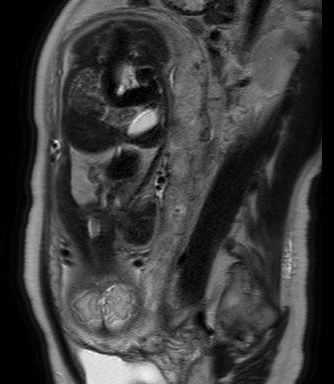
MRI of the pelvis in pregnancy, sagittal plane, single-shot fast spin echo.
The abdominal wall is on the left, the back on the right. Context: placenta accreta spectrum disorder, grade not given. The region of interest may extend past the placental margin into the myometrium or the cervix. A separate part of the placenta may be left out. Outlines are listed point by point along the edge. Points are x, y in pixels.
At its thickest the placenta accreta region of interest measures about 10% of its long extent. It spans about 85% of the picture's height.
{"placenta accreta region of interest": "outline 166,11 186,28 202,56 205,121 187,215 167,280 159,330 135,341 128,334 140,317 144,294 142,272 155,249 168,185 178,48 174,31 162,16"}